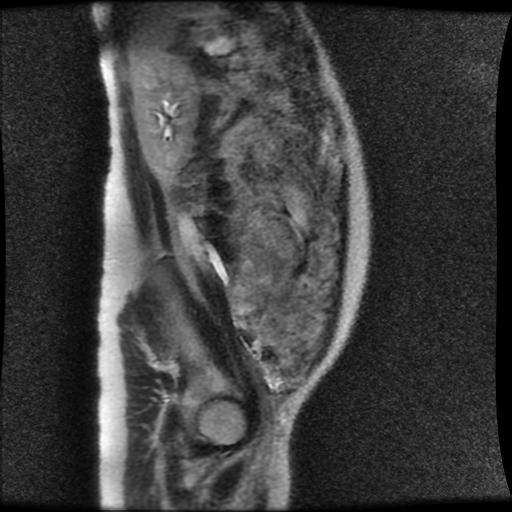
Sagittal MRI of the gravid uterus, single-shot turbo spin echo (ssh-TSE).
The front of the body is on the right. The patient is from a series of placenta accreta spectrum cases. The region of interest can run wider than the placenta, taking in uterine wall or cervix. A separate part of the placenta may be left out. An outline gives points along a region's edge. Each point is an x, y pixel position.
The region of interest for placenta accreta is at most about 45% as thick as it is long. It fills about 6% of the picture.
Region of interest for placenta accreta: outline (326, 151) (309, 233) (299, 245) (281, 204) (249, 197) (234, 210) (234, 329) (268, 373) (285, 380) (314, 363) (335, 287) (337, 167).